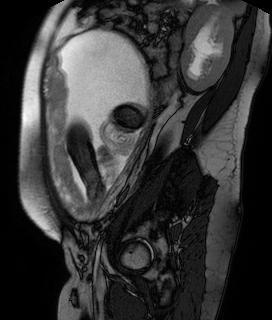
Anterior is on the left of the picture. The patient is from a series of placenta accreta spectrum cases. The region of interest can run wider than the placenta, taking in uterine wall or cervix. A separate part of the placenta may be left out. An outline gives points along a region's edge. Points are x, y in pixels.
Placental MRI, sagittal, balanced steady-state free precession, slices from one side toward the other.
Image 1: placenta accreta region of interest, outline 55,48 57,65 62,72 65,85 61,147 70,165 71,178 81,200 81,204 74,212 66,205 54,187 46,141 43,76 47,55.
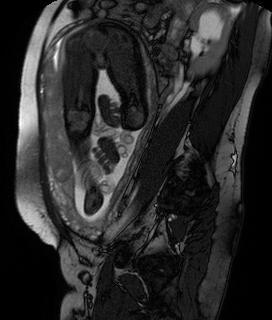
Image 2: region of interest, outline 55,39 52,53 53,70 59,79 63,129 72,169 73,203 84,220 90,223 100,220 102,232 93,240 89,240 69,228 56,212 47,188 43,121 38,100 38,75 44,54 52,40.
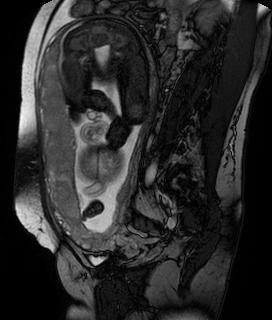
Image 3: region of interest, outline 65,27 58,40 56,68 73,134 73,185 78,211 84,226 93,232 102,234 116,222 118,228 112,246 101,249 81,248 57,223 43,172 39,80 45,48 52,36.
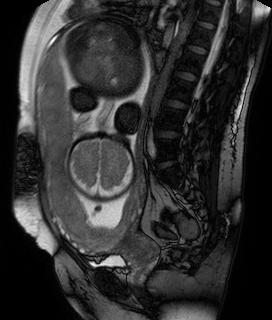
Image 4: region of interest, outline 55,34 57,65 62,71 65,88 63,107 68,112 71,124 64,163 70,188 81,207 86,224 111,230 120,224 136,178 140,152 146,189 139,229 159,249 153,268 139,270 118,253 89,256 81,252 62,235 51,215 39,143 36,102 41,58.
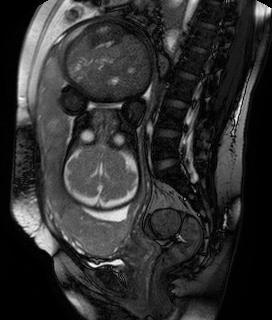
Image 5: region of interest, outline 52,47 63,78 56,94 57,106 68,132 58,165 63,191 83,213 101,222 121,224 132,205 150,191 141,218 142,232 159,248 152,262 140,270 123,258 90,258 75,252 50,230 42,214 36,92.
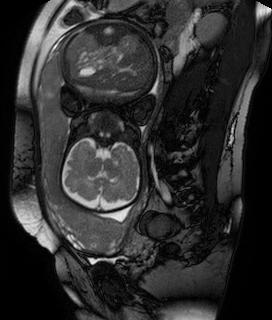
Image 6: region of interest, outline 57,42 56,67 60,78 56,93 65,118 56,171 61,196 91,218 117,223 122,223 138,204 129,234 119,252 94,255 71,246 54,230 44,207 37,88 50,48.
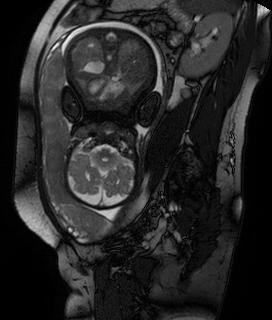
Image 7: region of interest, outline 68,31 59,44 64,71 59,105 66,135 60,187 74,201 111,223 105,238 85,243 78,242 68,234 54,218 43,182 38,119 39,81 49,49.
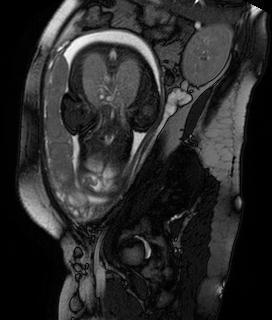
Image 8: region of interest, outline 57,52 65,61 63,89 56,99 57,116 70,140 72,182 88,203 110,202 91,221 72,220 67,215 56,200 47,174 43,90 49,59.
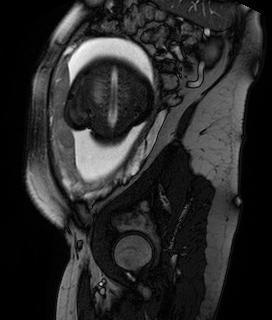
Image 9: region of interest, outline 62,54 67,79 60,113 72,133 77,171 87,182 103,182 103,192 92,199 75,196 60,181 49,145 48,98 56,61.